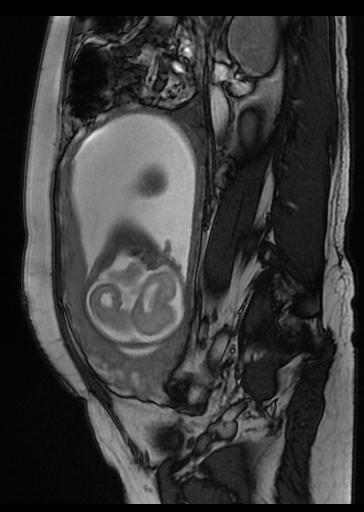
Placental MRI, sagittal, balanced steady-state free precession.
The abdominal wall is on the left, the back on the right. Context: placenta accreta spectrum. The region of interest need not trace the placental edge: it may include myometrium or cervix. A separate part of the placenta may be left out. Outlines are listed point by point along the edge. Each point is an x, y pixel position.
Position of the placental region of interest: outline 65,201 72,211 83,244 84,315 89,329 101,341 127,356 145,354 167,343 189,318 187,338 170,375 144,393 115,392 87,362 67,321 61,274 61,222.
The region fills about 3% of the picture. At its thickest the region measures about 20% of its long extent.